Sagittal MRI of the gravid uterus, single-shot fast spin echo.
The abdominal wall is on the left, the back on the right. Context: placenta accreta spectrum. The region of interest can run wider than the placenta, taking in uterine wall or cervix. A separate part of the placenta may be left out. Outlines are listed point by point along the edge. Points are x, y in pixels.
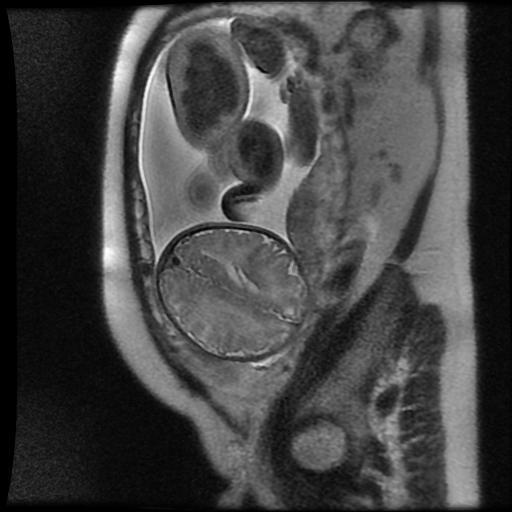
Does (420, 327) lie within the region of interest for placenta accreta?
No, it lies outside the region.
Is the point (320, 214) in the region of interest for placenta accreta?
Yes, it lies within the region.
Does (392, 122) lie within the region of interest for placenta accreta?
No, it is outside.
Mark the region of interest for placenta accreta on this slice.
Region of interest for placenta accreta: outline 338,127 351,158 334,264 311,336 276,390 256,400 226,394 207,385 190,368 165,326 212,359 256,369 283,360 300,342 311,287 290,231 291,205 322,154 326,137.